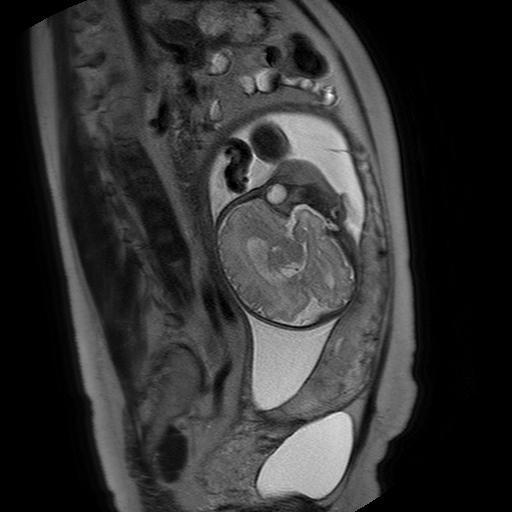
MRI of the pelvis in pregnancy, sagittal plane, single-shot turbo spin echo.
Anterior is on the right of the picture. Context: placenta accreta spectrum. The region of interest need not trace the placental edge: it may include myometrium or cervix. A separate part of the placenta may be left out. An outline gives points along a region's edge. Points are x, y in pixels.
{"placental region of interest": "outline 374,210 362,234 360,293 333,327 310,378 279,409 255,415 281,421 324,415 350,404 368,381 389,291 385,223"}
The region spans about 40% of the picture's height.